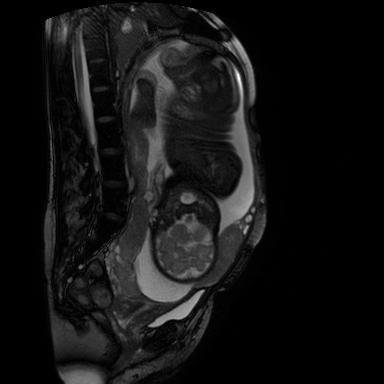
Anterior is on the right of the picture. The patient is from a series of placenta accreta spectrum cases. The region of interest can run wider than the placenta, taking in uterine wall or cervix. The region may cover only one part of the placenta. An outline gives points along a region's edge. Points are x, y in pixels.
Placental MRI, sagittal, BTFE (balanced gradient echo).
{"region of interest for placenta accreta": "outline 126,116 123,122 127,170 133,188 128,216 119,234 107,245 104,261 113,299 108,311 123,327 137,330 183,302 197,289 213,284 230,267 247,234 239,226 226,226 213,272 181,300 157,303 143,295 135,280 133,258 142,243 146,226 142,191 148,143 139,127"}
From top to bottom the region covers roughly 55% of the picture.